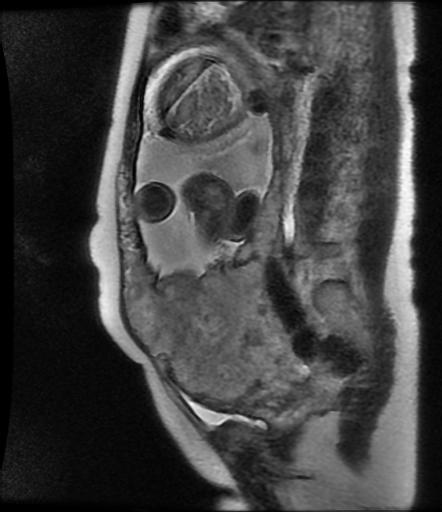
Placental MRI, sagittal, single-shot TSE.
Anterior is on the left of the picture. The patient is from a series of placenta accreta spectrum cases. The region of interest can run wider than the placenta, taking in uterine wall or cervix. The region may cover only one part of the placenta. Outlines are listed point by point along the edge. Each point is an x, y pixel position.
Position of the placenta accreta region of interest: outline 272,198 280,201 264,268 269,304 294,358 309,373 297,398 277,411 216,409 190,395 130,328 123,300 127,270 139,254 156,287 170,274 203,277 248,245.
- From top to bottom the region covers roughly 40% of the picture.